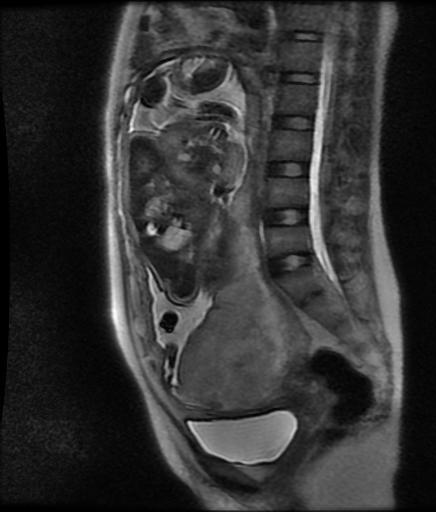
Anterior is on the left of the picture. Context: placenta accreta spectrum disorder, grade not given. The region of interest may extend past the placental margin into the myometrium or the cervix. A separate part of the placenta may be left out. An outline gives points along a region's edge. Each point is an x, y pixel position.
Sagittal MRI of the gravid uterus, single-shot turbo spin echo.
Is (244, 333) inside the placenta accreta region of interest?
Yes.
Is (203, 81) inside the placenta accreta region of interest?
No.
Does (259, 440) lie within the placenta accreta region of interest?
No.
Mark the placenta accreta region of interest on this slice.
Placenta accreta region of interest: outline 254,174 263,260 310,349 280,402 228,413 188,409 175,396 180,358 236,275 232,206.